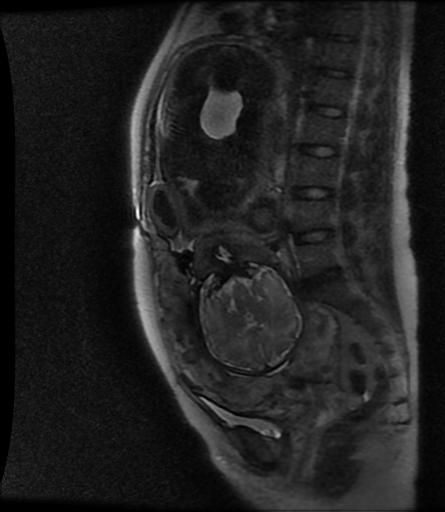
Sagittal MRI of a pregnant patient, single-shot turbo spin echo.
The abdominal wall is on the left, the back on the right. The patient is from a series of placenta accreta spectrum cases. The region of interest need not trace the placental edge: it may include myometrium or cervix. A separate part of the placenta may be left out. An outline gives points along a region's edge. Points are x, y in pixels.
{"placental region of interest": "outline 148,236 166,244 176,265 207,360 225,374 247,380 283,375 298,354 305,333 299,297 321,307 337,323 335,376 352,404 312,427 291,428 259,416 236,415 191,388 162,320"}
The region takes up about 6% of the picture's area. From top to bottom the region covers roughly 40% of the picture.